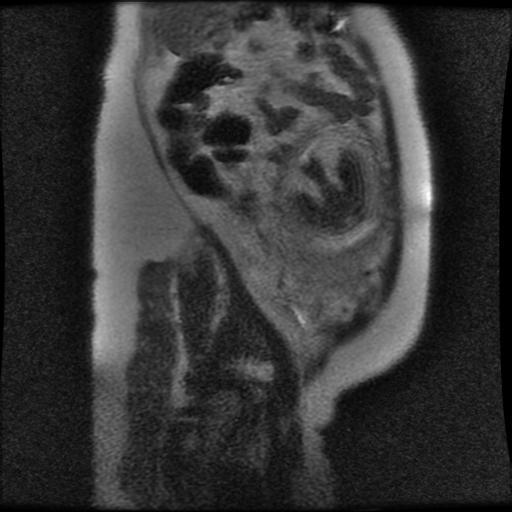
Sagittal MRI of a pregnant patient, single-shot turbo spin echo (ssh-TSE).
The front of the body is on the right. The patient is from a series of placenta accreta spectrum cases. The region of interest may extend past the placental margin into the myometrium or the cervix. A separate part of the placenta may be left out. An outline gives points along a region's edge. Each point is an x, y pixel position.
At its thickest the placental region of interest measures about 50% of its long extent.
Placental region of interest: outline 265,209 269,256 287,304 306,314 342,313 378,268 384,221 362,239 326,252 302,243.